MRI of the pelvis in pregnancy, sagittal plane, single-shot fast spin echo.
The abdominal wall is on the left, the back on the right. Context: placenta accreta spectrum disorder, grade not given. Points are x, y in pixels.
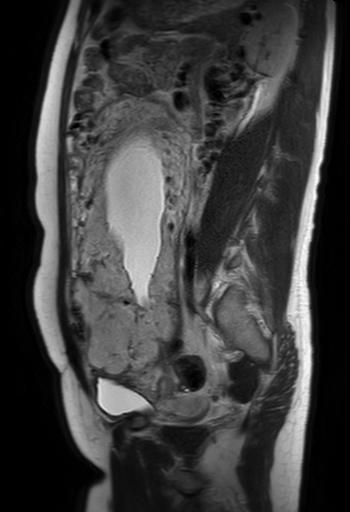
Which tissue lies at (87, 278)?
Placenta.
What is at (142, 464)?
Hip or thigh muscle.
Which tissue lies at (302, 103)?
Paraspinal muscle.
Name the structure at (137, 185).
Amniotic fluid.
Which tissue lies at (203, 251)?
Iliopsoas muscle.